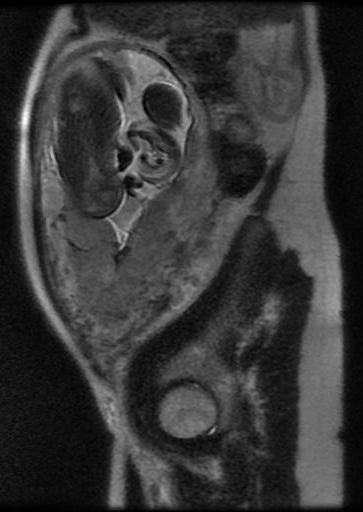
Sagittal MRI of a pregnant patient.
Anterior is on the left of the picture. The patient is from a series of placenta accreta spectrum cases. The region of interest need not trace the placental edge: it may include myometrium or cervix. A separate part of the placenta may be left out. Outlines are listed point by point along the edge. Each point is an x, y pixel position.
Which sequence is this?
Single-shot turbo spin echo (ssh-TSE).
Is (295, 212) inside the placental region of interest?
No, it lies outside the region.
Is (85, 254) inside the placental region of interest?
Yes, it lies within the region.
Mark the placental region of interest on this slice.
Placental region of interest: outline 192,94 201,101 215,147 218,204 169,305 126,349 93,349 66,320 42,256 39,174 44,163 61,180 77,215 107,223 120,263 138,221 185,164 194,128.